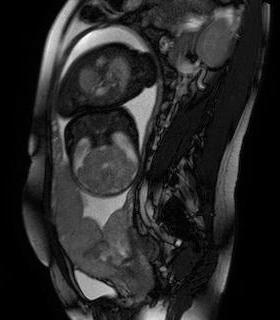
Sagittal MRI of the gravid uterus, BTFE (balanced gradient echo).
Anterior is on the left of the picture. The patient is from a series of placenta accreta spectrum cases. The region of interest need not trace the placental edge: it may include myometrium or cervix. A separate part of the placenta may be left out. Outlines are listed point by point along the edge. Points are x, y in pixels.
From top to bottom the placental region of interest covers roughly 40% of the picture.
Placental region of interest: outline (61, 159) (67, 166) (69, 181) (80, 192) (78, 214) (96, 221) (101, 240) (111, 216) (133, 211) (136, 240) (154, 269) (151, 290) (135, 294) (121, 280) (91, 275) (62, 251) (50, 199) (54, 161).